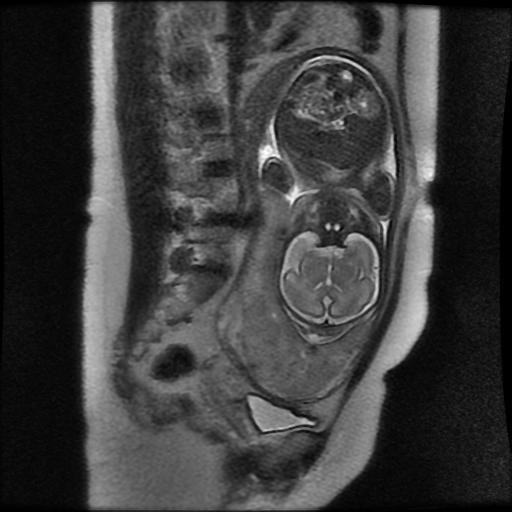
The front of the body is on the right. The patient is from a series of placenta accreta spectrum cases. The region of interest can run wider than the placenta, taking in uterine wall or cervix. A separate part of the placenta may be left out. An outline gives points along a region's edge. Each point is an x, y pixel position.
Sagittal MRI of a pregnant patient, single-shot fast spin echo.
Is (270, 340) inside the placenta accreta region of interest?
Yes, it lies within the region.
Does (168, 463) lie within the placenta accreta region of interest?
No.
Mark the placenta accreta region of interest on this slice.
Placenta accreta region of interest: outline 264,186 253,191 257,216 247,250 217,311 217,332 230,358 255,387 288,404 315,401 335,390 354,367 368,342 370,325 357,325 324,344 311,344 293,328 277,302 272,277 286,202.